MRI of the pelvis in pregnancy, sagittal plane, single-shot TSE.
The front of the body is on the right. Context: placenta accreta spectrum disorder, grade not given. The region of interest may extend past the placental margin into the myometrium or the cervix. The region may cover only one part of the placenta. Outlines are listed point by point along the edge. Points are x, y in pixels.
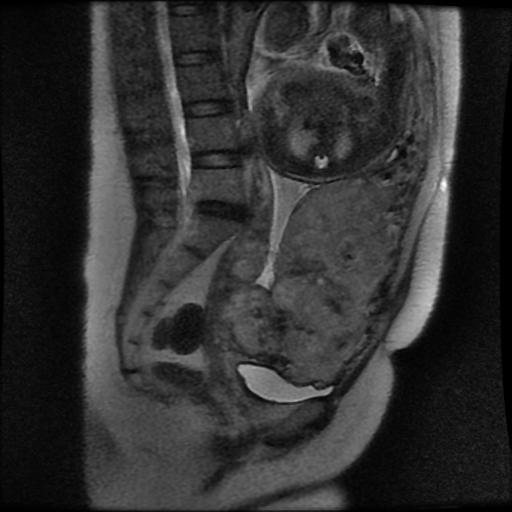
Position of the placental region of interest: outline 247,123 248,199 241,230 207,293 208,356 225,368 268,367 295,385 318,388 337,380 369,340 413,198 413,129 375,173 313,191 297,207 271,289 257,283 269,240 270,181.
- The region spans about 50% of the picture's height.